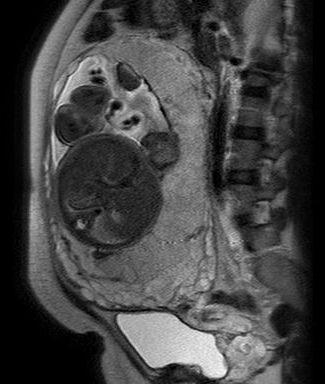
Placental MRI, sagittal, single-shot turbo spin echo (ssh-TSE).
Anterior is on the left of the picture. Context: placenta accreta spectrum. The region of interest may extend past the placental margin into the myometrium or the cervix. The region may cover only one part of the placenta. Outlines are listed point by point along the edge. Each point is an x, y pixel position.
At its thickest the placental region of interest measures about 30% of its long extent.
{"placental region of interest": "outline 140,35 173,42 191,53 206,86 215,270 204,293 174,313 106,310 75,289 85,261 115,258 152,231 163,208 167,177 181,153 181,138 149,79 127,60 92,49 114,38"}